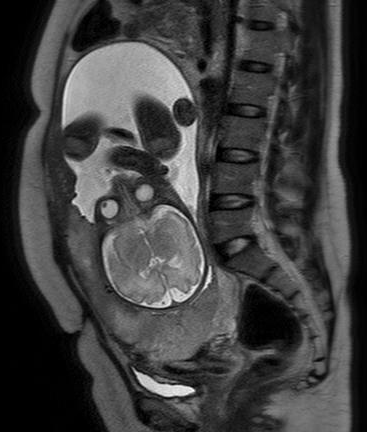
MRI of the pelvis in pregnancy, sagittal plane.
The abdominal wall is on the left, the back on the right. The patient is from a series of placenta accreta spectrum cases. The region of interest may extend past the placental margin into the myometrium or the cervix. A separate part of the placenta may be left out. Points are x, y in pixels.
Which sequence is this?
Single-shot fast spin echo.
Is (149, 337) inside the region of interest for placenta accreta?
Yes.
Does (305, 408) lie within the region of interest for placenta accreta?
No, it lies outside the region.
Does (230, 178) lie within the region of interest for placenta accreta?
No.